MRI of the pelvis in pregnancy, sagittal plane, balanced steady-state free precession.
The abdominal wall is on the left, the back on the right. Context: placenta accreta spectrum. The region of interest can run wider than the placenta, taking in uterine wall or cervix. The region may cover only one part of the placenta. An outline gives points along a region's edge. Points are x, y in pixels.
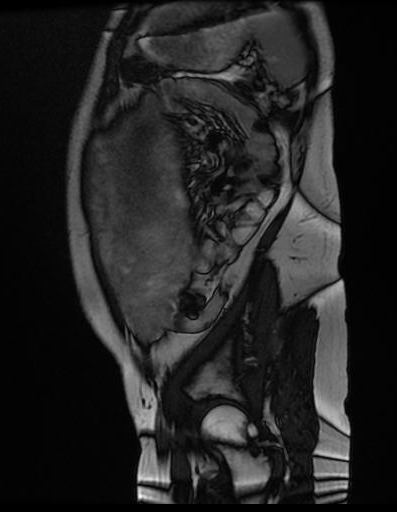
Region of interest for placenta accreta: outline 166,114 176,150 190,256 172,288 167,329 147,343 131,327 111,284 93,224 93,169 103,139 116,131 121,218 132,233 157,235 160,137.
Measurements: The region spans about 45% of the picture's height. It fills about 6% of the picture.